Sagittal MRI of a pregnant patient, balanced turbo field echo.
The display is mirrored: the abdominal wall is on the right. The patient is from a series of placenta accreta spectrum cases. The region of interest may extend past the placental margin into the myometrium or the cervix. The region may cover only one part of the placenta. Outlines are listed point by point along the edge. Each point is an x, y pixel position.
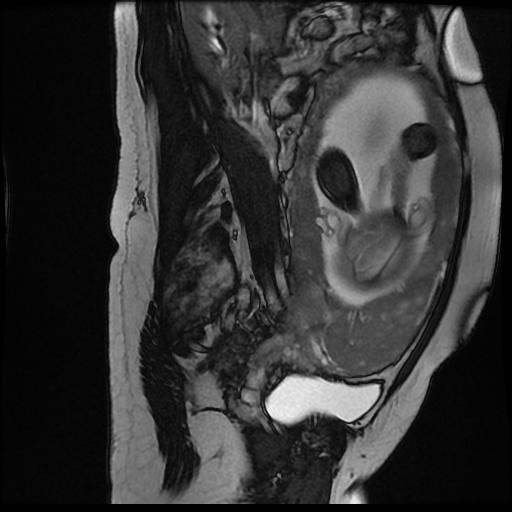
- The placental region of interest spans about 60% of the picture's height.
Placental region of interest: outline (421, 81) (435, 136) (436, 211) (425, 250) (401, 282) (366, 303) (346, 306) (329, 289) (308, 185) (322, 116) (314, 103) (303, 118) (289, 177) (290, 296) (274, 340) (286, 372) (349, 378) (377, 370) (400, 357) (422, 325) (454, 244) (461, 151) (452, 122).